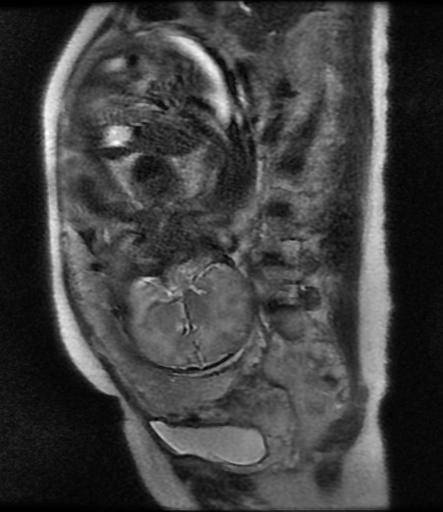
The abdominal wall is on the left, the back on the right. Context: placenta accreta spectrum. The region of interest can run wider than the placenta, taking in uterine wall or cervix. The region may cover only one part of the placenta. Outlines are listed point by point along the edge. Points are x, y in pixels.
Sagittal MRI of the gravid uterus, single-shot turbo spin echo.
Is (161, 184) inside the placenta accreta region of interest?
No.
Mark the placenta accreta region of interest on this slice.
Placenta accreta region of interest: outline 65,226 92,258 110,322 120,338 147,368 165,378 195,380 238,364 258,321 266,336 265,374 292,407 298,421 296,432 279,435 257,426 170,422 145,414 117,385 71,295.